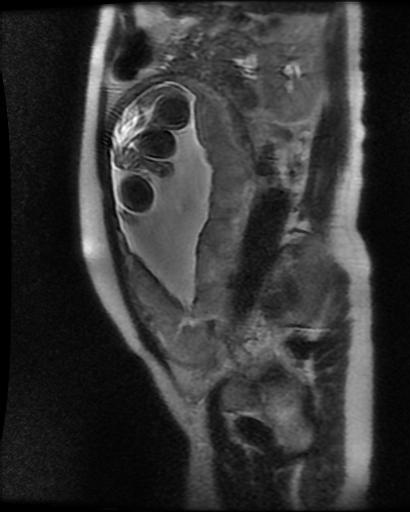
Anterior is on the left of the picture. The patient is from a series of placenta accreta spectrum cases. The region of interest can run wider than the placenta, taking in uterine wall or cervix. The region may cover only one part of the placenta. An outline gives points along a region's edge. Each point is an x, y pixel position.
Placental MRI, sagittal, single-shot TSE.
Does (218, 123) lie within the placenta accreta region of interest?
Yes, it lies within the region.
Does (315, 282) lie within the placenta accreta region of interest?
No, it is outside.
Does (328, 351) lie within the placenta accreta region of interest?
No, it lies outside the region.
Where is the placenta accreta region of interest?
Placenta accreta region of interest: outline 207,83 232,103 254,170 233,265 227,345 209,363 187,364 164,353 135,319 119,287 119,260 129,257 172,301 196,307 200,243 211,223 217,169 197,130 198,93.